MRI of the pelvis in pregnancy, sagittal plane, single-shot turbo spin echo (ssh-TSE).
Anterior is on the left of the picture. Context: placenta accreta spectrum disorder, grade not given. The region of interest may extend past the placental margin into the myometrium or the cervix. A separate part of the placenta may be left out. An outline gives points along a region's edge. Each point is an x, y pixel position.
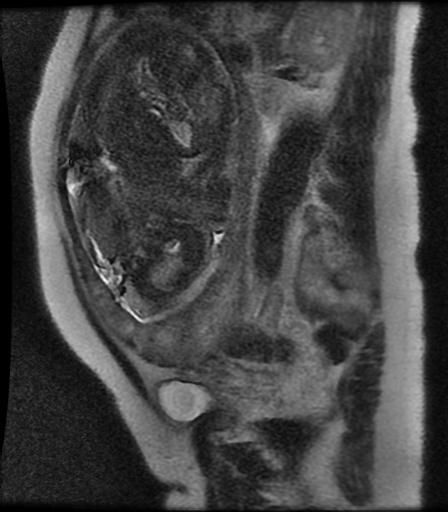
Position of the region of interest for placenta accreta: outline 243,212 236,320 210,356 176,367 146,364 122,343 99,311 74,238 120,305 141,320 161,320 183,312 205,290 216,270 221,240.
From top to bottom the region covers roughly 30% of the picture. It fills about 4% of the picture.